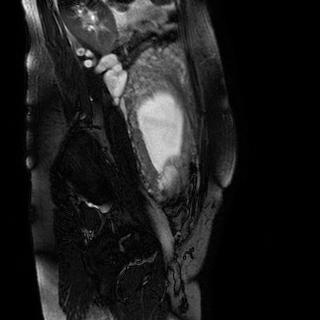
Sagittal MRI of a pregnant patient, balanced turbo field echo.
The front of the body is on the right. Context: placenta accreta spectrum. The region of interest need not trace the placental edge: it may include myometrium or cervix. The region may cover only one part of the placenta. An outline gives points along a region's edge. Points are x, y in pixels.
From top to bottom the placental region of interest covers roughly 15% of the picture. At its thickest the region measures about 40% of its long extent.
{"placental region of interest": "outline 195,146 181,156 171,157 165,162 163,171 159,175 150,173 148,190 156,200 161,201 168,197 170,201 183,182 185,189"}